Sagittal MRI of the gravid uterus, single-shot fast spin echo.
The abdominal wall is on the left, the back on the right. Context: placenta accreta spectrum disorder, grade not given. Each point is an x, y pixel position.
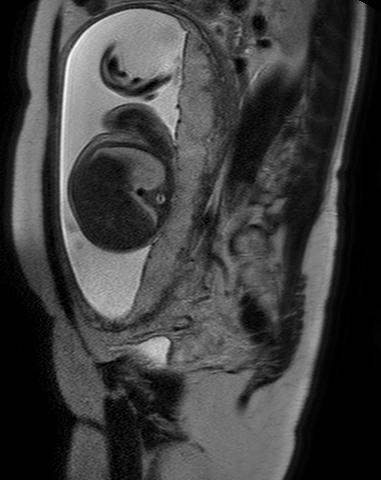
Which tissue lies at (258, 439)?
Subcutaneous fat.
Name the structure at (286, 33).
Maternal bowel.
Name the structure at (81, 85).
Amniotic fluid.
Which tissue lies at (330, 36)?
Paraspinal muscle.
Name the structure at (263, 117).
Iliopsoas muscle.